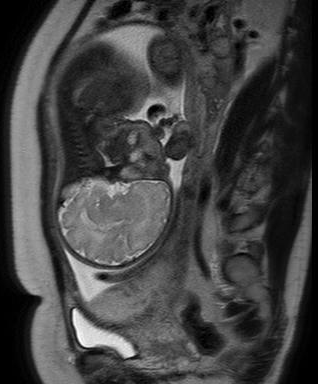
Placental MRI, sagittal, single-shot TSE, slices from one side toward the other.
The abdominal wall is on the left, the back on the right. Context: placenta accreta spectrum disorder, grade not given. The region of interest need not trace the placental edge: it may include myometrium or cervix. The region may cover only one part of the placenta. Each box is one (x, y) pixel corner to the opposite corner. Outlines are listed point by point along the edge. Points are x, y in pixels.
Image 1: placental region of interest, outline 194,180 189,240 176,283 174,329 151,346 94,322 83,311 86,299 127,282 162,255.
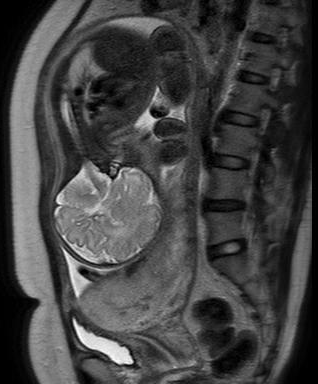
Image 2: region of interest, outline 195,155 196,263 180,317 199,355 190,366 166,371 156,369 141,351 90,320 75,298 93,281 137,267 159,248 173,215 167,174.
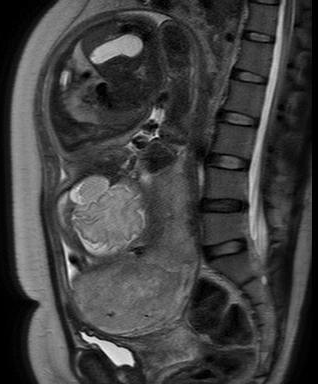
Image 3: region of interest, outline 177,164 192,170 197,269 179,321 180,333 166,345 132,349 102,337 76,318 69,291 79,273 141,250 156,235 154,179.
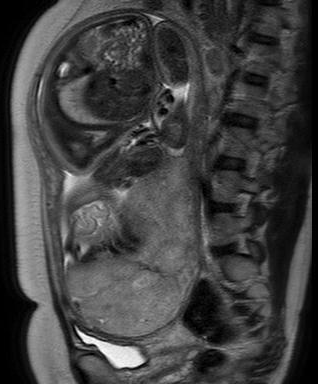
Image 4: region of interest, box (63, 154) to (201, 341).
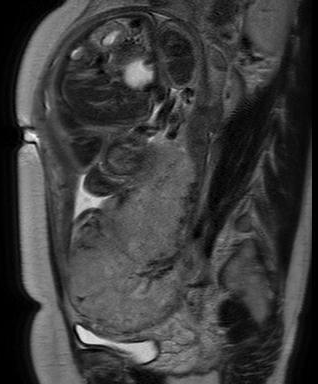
Image 5: region of interest, box (59, 142) to (203, 333).
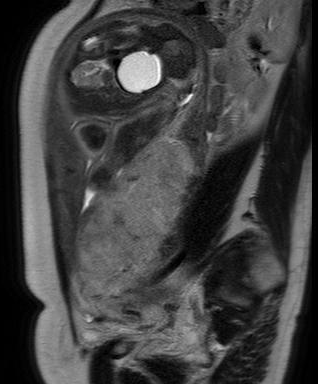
Image 6: region of interest, outline 162,135 181,136 195,149 204,171 175,247 112,301 81,300 71,277 81,224 116,183 120,165.
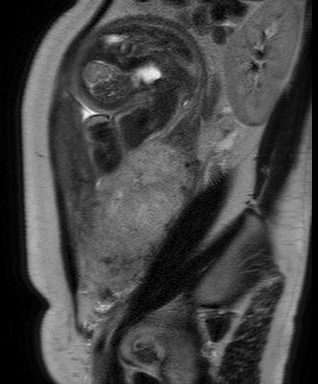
Image 7: region of interest, box (84, 139) to (195, 295).
The region is largest on image 5.